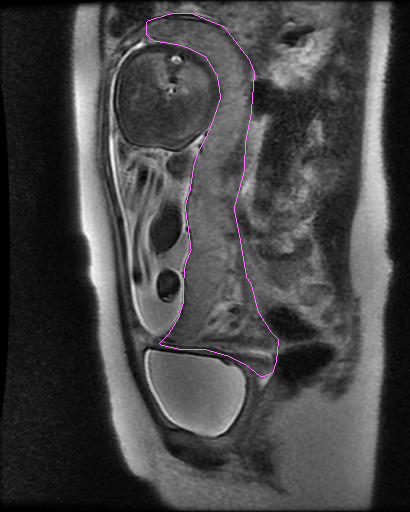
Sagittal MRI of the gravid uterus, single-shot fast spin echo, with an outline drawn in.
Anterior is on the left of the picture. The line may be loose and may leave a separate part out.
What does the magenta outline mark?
The placental region of interest. At its thickest the region measures about 20% of its long extent.